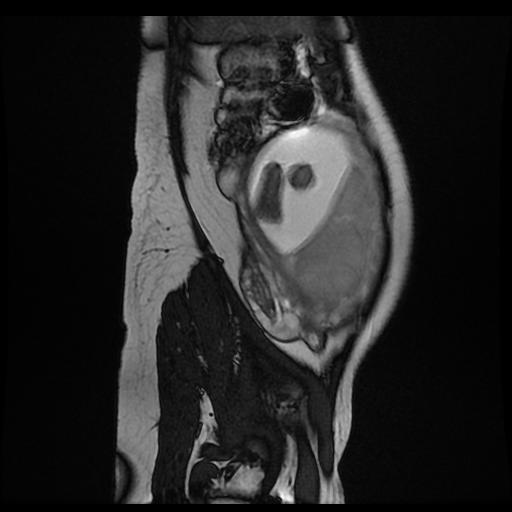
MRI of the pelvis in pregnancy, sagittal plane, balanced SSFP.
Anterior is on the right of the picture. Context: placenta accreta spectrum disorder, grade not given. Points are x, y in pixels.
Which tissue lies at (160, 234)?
Subcutaneous fat.
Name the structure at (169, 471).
Gluteal muscle.
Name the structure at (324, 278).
Placenta.
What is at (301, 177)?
Fetal limb.